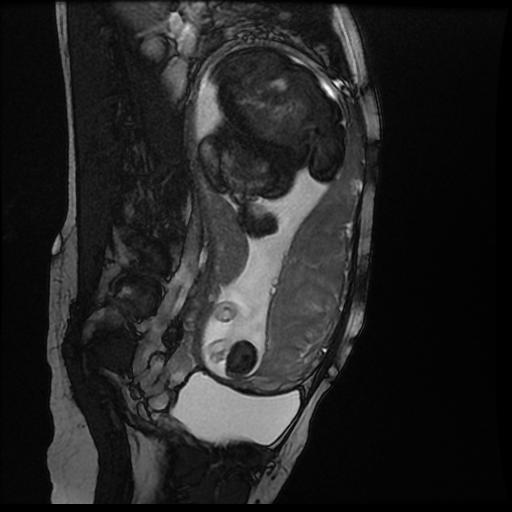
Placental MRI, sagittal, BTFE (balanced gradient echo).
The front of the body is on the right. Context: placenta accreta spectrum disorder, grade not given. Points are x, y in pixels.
Paraspinal muscle: (108, 213).
Maternal bladder: (264, 420).
Subcutaneous fat: (78, 460).
Pubic bone: (238, 464).